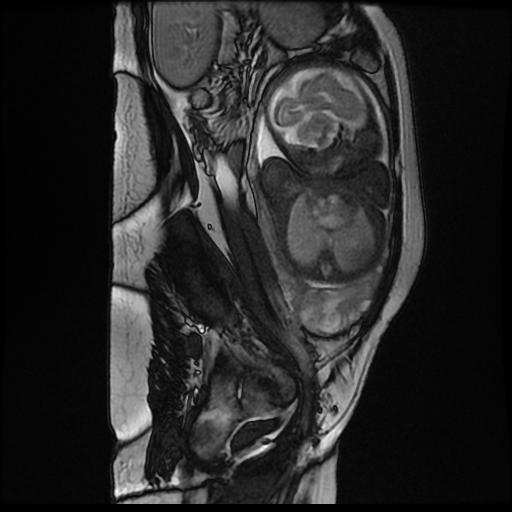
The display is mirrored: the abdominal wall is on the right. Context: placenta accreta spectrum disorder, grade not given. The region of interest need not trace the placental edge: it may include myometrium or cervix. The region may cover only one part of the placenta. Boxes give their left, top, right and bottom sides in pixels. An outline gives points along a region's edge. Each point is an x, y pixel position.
Sagittal MRI of a pregnant patient, balanced steady-state free precession, slices from one side toward the other.
Image 1: region of interest for placenta accreta, outline (383, 271) (354, 285) (320, 290) (295, 279) (293, 311) (301, 325) (311, 333) (342, 329) (365, 311) (378, 290).
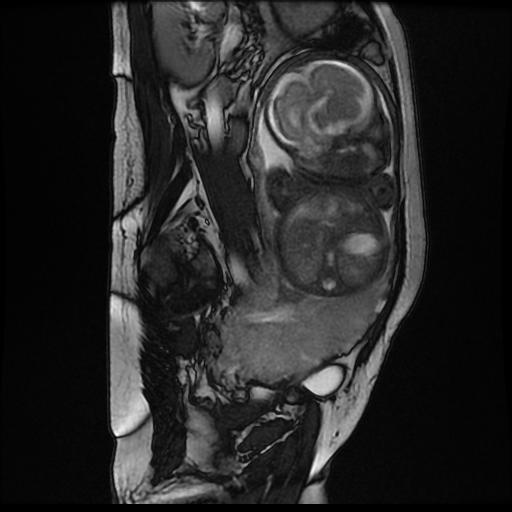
Image 2: region of interest, outline (258, 147) (247, 153) (265, 254) (251, 285) (224, 316) (221, 345) (223, 362) (236, 377) (266, 383) (295, 378) (349, 352) (385, 299) (397, 225) (375, 284) (336, 299) (295, 297) (277, 270).
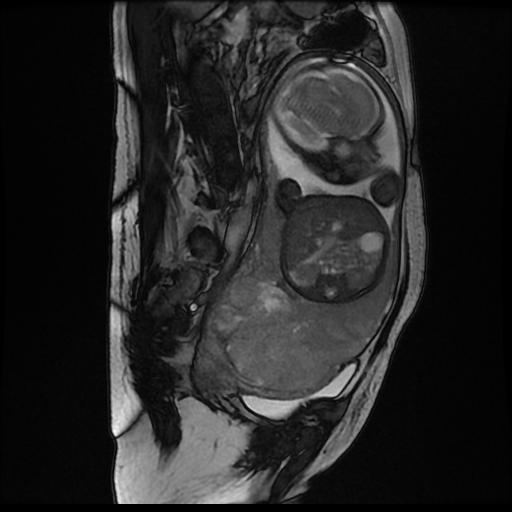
Image 3: region of interest, outline (272, 160) (263, 171) (254, 235) (203, 319) (193, 384) (204, 395) (306, 398) (363, 349) (392, 302) (399, 210) (385, 272) (371, 295) (314, 305) (284, 283) (278, 263) (282, 213) (272, 192) (278, 168).
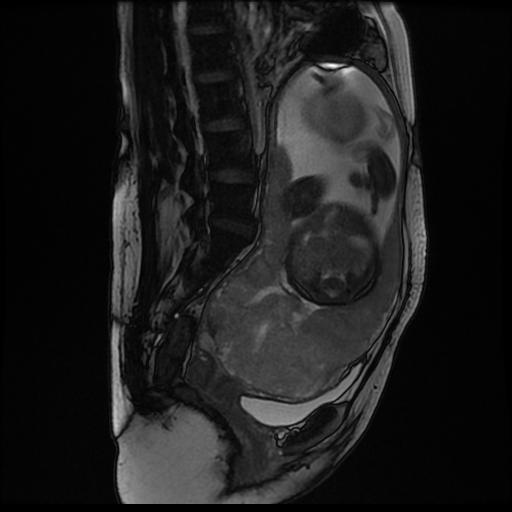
Image 4: region of interest, outline (274, 144) (265, 154) (259, 239) (213, 288) (193, 340) (186, 379) (217, 400) (243, 389) (293, 404) (334, 388) (369, 351) (397, 297) (400, 206) (374, 288) (359, 302) (309, 311) (281, 284) (277, 269) (290, 216) (283, 184) (290, 169).
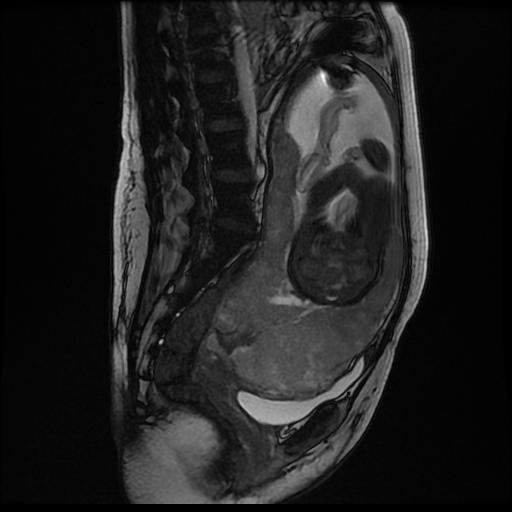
Image 5: region of interest, outline (271, 127) (259, 240) (204, 330) (194, 375) (218, 393) (236, 387) (265, 399) (303, 401) (333, 386) (386, 318) (399, 279) (399, 219) (392, 221) (382, 271) (358, 302) (301, 305) (286, 290) (280, 266) (295, 146).
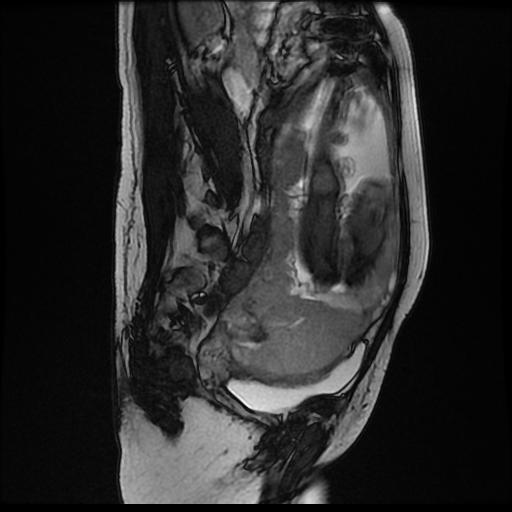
Image 6: region of interest, outline (287, 113) (272, 146) (268, 244) (202, 341) (197, 365) (206, 381) (247, 378) (302, 387) (325, 379) (387, 307) (396, 283) (399, 227) (390, 199) (382, 248) (359, 288) (308, 292) (293, 256) (294, 189) (307, 137).
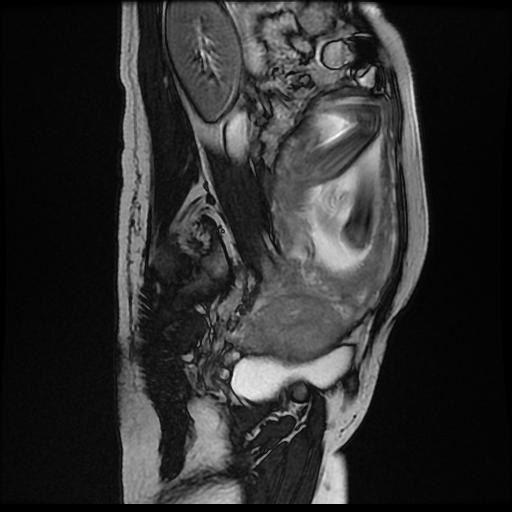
Image 7: region of interest, outline (313, 107) (302, 113) (286, 135) (278, 159) (274, 230) (283, 247) (280, 261) (256, 285) (252, 306) (231, 335) (246, 356) (274, 356) (285, 366) (312, 361) (335, 349) (369, 312) (391, 263) (396, 238) (392, 176) (382, 143) (378, 229) (370, 253) (340, 279) (323, 275) (313, 265) (312, 235) (298, 176) (298, 159) (314, 141).
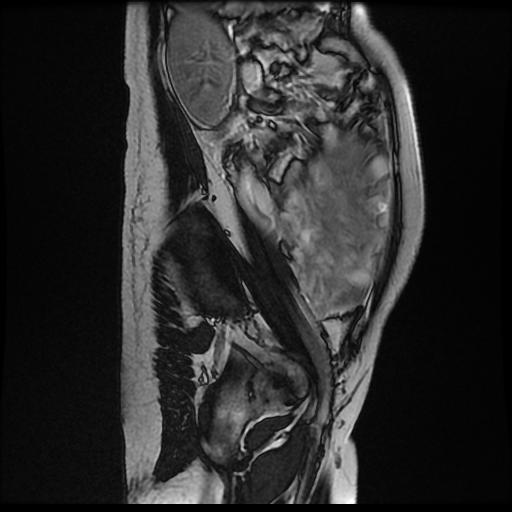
Image 8: region of interest, box left=282, top=134, right=391, bottom=315.